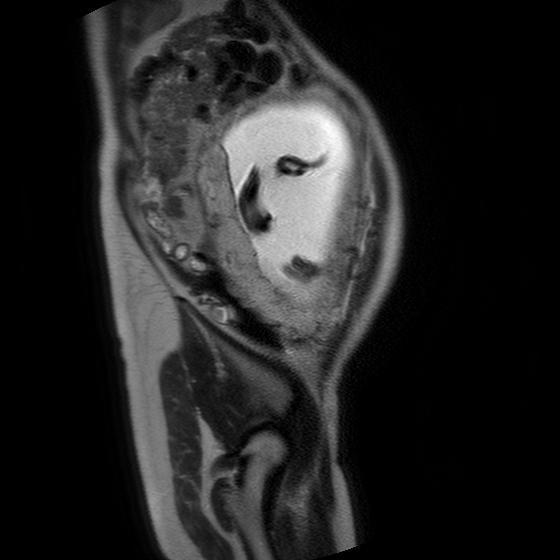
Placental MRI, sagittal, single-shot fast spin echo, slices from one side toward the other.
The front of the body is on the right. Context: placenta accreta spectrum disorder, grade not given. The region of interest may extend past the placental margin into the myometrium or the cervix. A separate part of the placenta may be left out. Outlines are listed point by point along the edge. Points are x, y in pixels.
Image 1: region of interest for placenta accreta, outline 207,138 200,149 197,180 209,230 231,293 264,321 276,325 284,338 312,335 328,317 329,308 294,303 285,291 272,287 260,274 253,245 236,217 225,152 218,141.
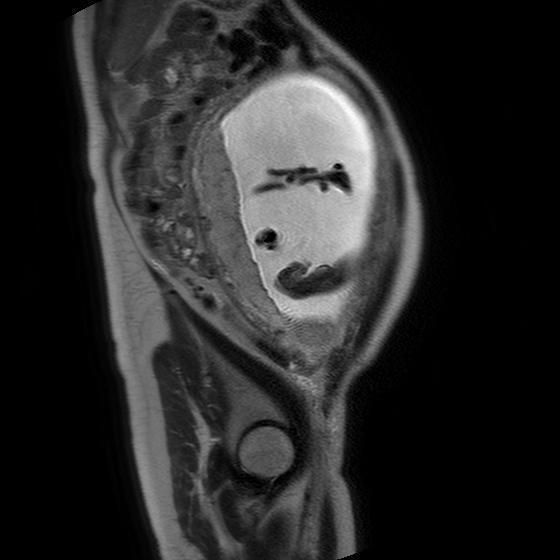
Image 2: region of interest, outline 211,118 193,142 190,182 200,224 233,303 253,328 295,359 310,364 331,357 345,338 349,318 335,326 292,322 268,298 247,245 238,190.
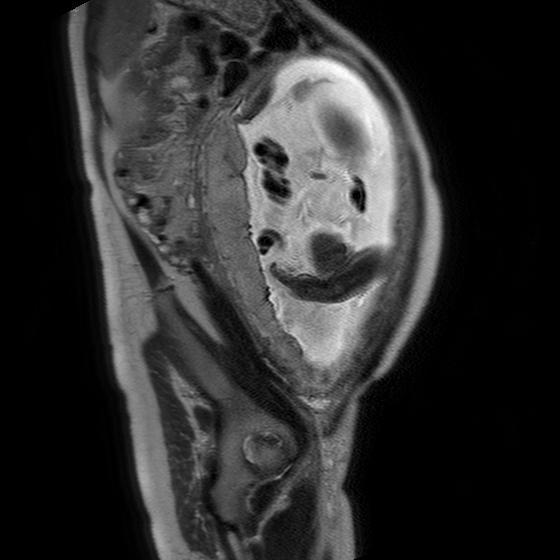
Image 3: region of interest, outline 221,111 201,135 196,174 209,243 233,299 272,368 295,388 320,391 338,382 302,362 295,340 276,319 250,239 250,210 240,175 242,141 232,119.
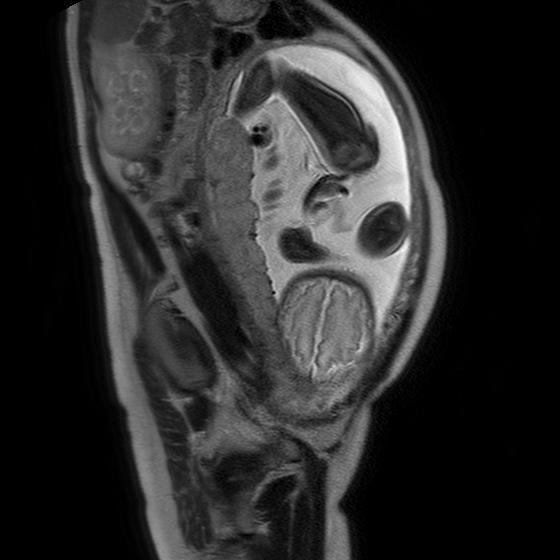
Image 4: region of interest, outline 219,115 201,120 196,141 205,235 260,350 269,377 262,398 275,413 304,421 328,418 347,405 375,368 324,385 305,383 289,369 276,341 265,257 250,232 255,208 245,192 251,145 233,118.
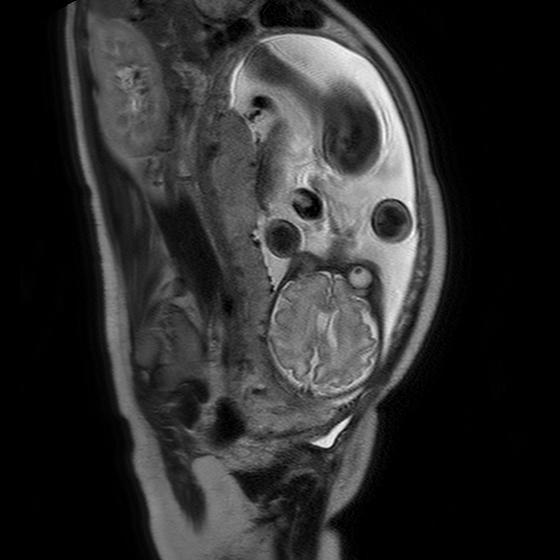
Image 5: region of interest, outline 223,112 201,114 199,148 204,196 236,288 229,362 232,399 244,411 253,433 270,438 298,435 327,425 347,409 327,409 289,395 275,377 266,351 268,293 251,241 253,164 248,129 233,113.
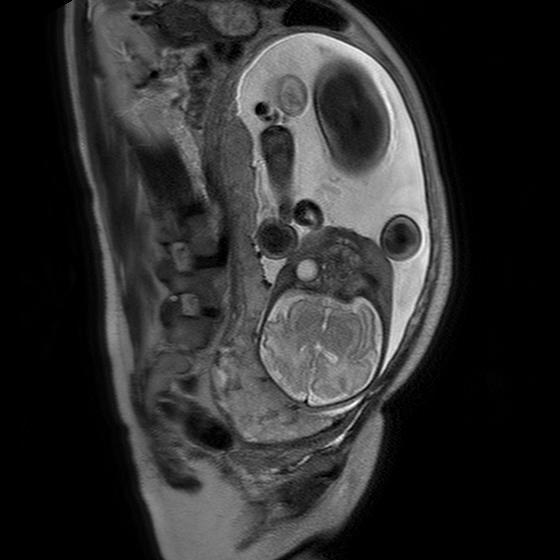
Image 6: region of interest, outline 237,117 225,120 212,142 231,213 236,292 215,360 213,384 238,443 231,458 258,476 279,464 292,464 336,438 350,414 331,418 291,408 272,393 252,353 251,331 265,282 247,238 253,222 253,174 250,139.
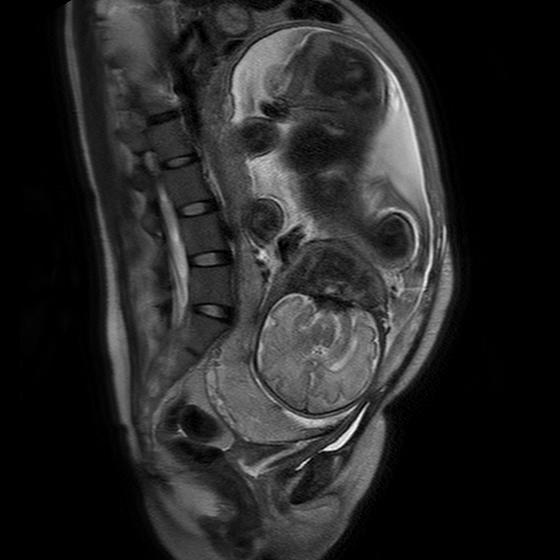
Image 7: region of interest, outline 228,134 219,159 220,181 229,206 241,268 235,314 207,362 207,390 220,418 237,430 229,448 231,453 242,472 254,478 288,466 324,442 364,400 381,390 409,346 424,309 426,288 414,316 350,414 329,431 305,431 278,413 254,368 253,336 263,298 263,275 251,246 250,175.
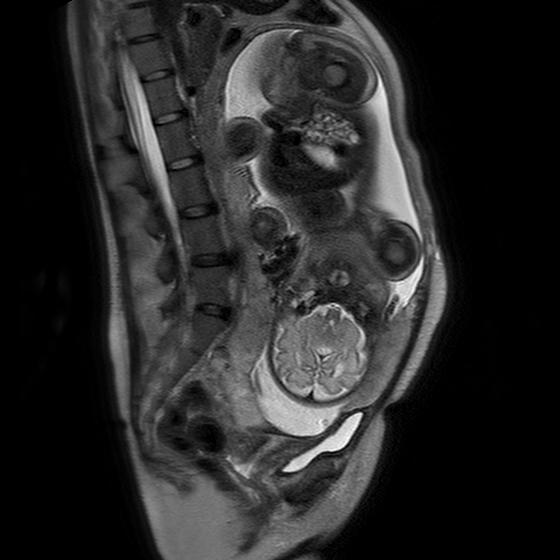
Image 8: region of interest, outline 410,309 403,310 375,344 369,375 341,413 358,409 375,400 384,388 408,338.
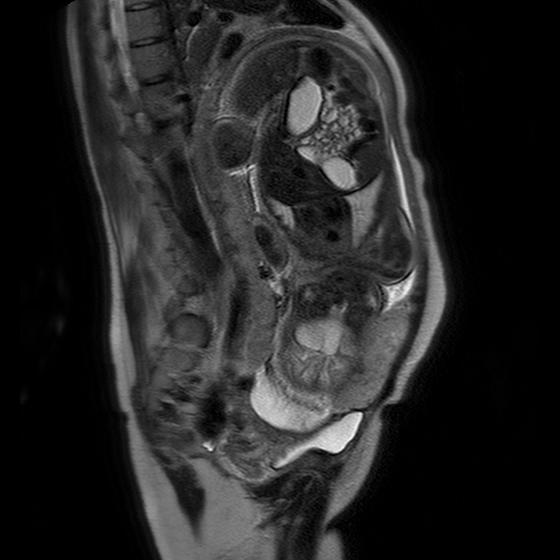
Image 9: region of interest, outline 205,169 205,192 212,213 235,250 248,281 245,335 233,376 231,421 224,435 223,453 235,465 252,469 266,463 294,436 312,432 334,416 378,399 407,337 410,307 406,298 380,317 370,333 361,368 350,377 334,410 321,425 295,434 264,424 250,408 249,383 272,344 272,294 254,266 254,249 245,230 241,175.
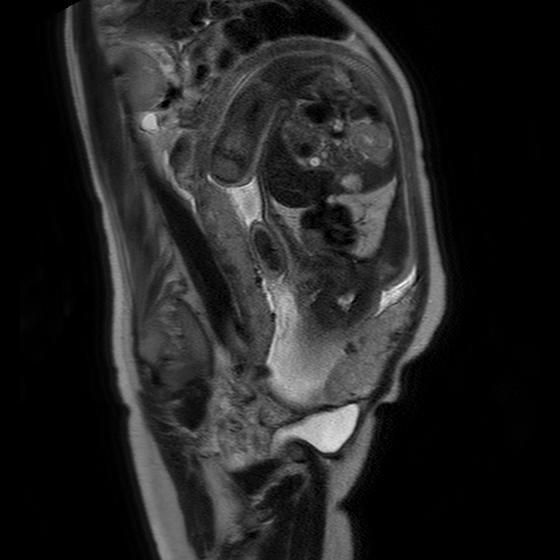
Image 10: region of interest, outline 205,179 199,179 196,183 194,197 224,270 241,300 251,344 243,383 238,393 246,420 260,425 278,425 299,415 367,396 390,362 408,326 417,289 374,320 354,341 336,364 328,382 326,396 318,406 284,408 269,396 261,380 271,323 245,243 229,202.
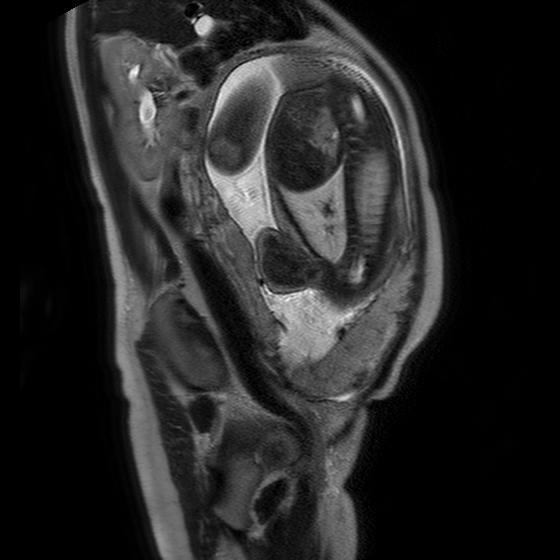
Image 11: region of interest, outline 209,208 204,223 258,346 268,367 291,388 315,399 342,392 382,356 413,297 412,250 400,275 330,355 291,375 281,363 274,317 257,290 251,251 223,213.
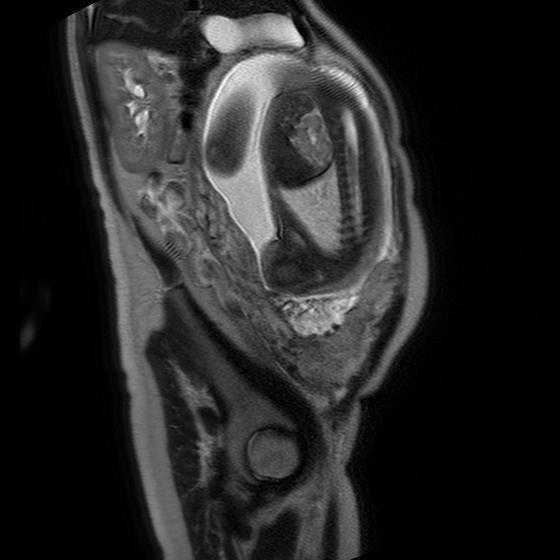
Image 12: region of interest, outline 202,193 214,245 262,342 291,377 310,391 345,389 366,366 380,336 395,288 390,261 374,268 362,300 345,314 341,326 323,337 297,339 265,299 249,245 224,218 218,195.